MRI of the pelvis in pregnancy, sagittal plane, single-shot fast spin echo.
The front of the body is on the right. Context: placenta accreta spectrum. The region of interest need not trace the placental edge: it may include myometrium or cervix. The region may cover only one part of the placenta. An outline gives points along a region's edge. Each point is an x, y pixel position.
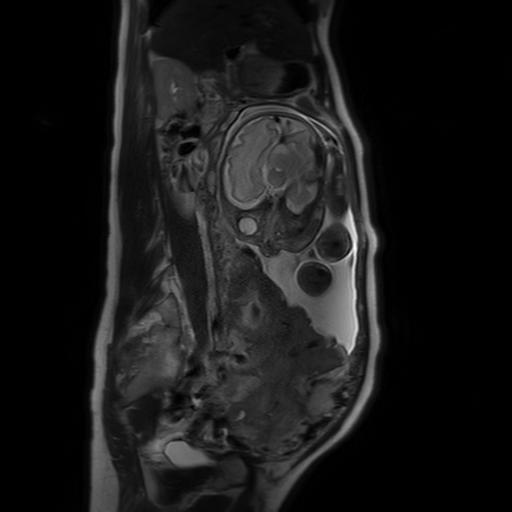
Position of the placenta accreta region of interest: outline 220,226 211,226 219,339 190,358 190,374 168,410 183,436 214,457 248,453 271,459 304,452 343,412 364,369 364,353 347,355 335,339 312,330 306,315 263,279 249,248.
The region takes up about 9% of the picture's area. It is at most about 55% as thick as it is long.